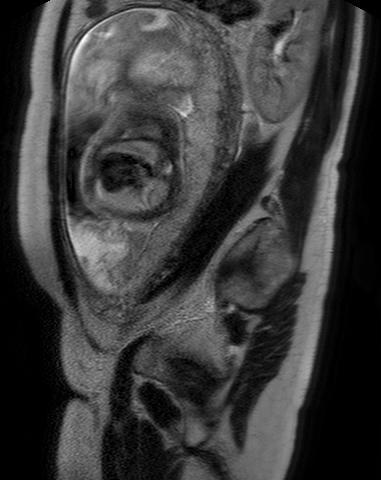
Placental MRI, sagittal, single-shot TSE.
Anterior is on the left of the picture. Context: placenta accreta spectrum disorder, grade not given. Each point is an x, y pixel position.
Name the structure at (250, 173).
Iliopsoas muscle.
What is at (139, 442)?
Hip or thigh muscle.
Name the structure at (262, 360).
Gluteal muscle.
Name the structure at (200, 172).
Placenta.
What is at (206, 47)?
Myometrium.